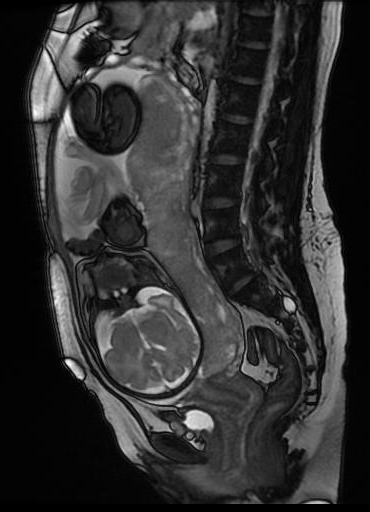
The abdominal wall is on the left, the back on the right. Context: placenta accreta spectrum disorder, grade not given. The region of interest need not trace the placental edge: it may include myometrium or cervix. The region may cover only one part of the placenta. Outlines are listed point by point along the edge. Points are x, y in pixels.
Placental MRI, sagittal, balanced steady-state free precession.
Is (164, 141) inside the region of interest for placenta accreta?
Yes, it is inside.
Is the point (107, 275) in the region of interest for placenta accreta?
No, it is outside.
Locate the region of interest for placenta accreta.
Region of interest for placenta accreta: outline (158, 73) (192, 90) (202, 108) (193, 222) (218, 288) (242, 320) (238, 370) (262, 390) (252, 412) (180, 400) (198, 383) (208, 353) (203, 325) (191, 294) (150, 242) (141, 189) (128, 164) (143, 114) (143, 78).